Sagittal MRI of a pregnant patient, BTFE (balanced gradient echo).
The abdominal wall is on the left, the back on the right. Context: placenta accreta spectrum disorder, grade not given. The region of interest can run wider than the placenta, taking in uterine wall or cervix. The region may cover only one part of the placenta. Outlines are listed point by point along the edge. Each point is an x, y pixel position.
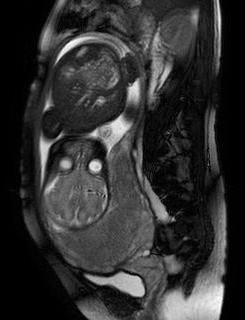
At its thickest the placental region of interest measures about 35% of its long extent. It fills about 10% of the picture.
Position of the placental region of interest: outline (130, 132) (137, 132) (131, 153) (153, 216) (147, 254) (159, 255) (164, 263) (162, 282) (152, 286) (122, 269) (110, 275) (92, 275) (66, 262) (50, 236) (51, 229) (74, 232) (109, 215) (109, 158).